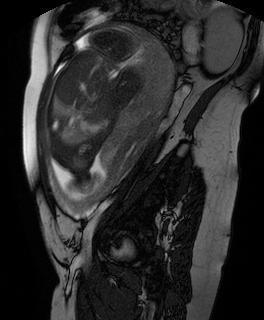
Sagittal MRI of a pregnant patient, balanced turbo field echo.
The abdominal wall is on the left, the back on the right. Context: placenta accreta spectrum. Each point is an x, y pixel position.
Maternal kidney: (225, 40).
Fetal limb: (99, 63).
Placenta: (164, 66) and (133, 120).
Iliopsoas muscle: (150, 188).